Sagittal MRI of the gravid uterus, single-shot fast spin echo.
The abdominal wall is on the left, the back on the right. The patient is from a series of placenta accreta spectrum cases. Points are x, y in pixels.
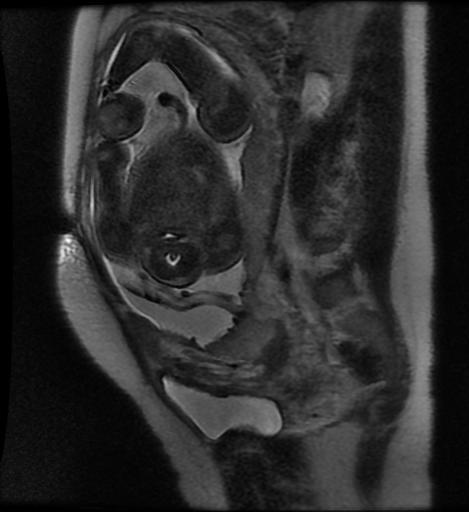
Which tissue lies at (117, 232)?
Fetal limb.
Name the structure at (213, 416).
Maternal bladder.
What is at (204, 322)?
Amniotic fluid.
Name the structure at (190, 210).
Fetal trunk.
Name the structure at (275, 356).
Cervix.